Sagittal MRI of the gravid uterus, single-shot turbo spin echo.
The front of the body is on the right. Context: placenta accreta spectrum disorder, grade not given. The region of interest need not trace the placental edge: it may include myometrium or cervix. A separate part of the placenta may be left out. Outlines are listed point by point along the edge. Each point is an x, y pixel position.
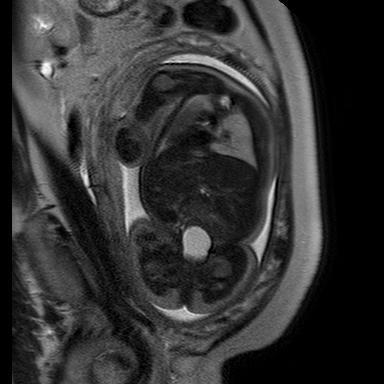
Region of interest for placenta accreta: outline 169,40 152,41 120,60 98,93 87,130 91,184 112,259 131,296 150,318 161,323 164,317 131,284 124,236 121,174 104,141 111,121 126,108 152,66 172,54 179,44.
- The region spans about 75% of the picture's height.